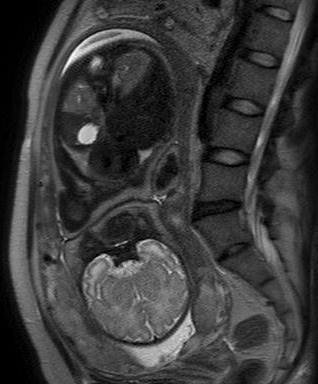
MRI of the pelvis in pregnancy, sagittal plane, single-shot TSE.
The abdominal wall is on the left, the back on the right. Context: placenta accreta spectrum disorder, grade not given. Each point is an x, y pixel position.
Position of the maternal bowel: (200, 41).
Position of the maternal vertebral body: (217, 97).
Position of the fetal trunk: (139, 120) and (116, 156).
Position of the fetal limb: (71, 198).
Position of the fetal brain: (162, 307).
Position of the rectum or sigmoid colon: (249, 333).
Position of the myometrium: (112, 363).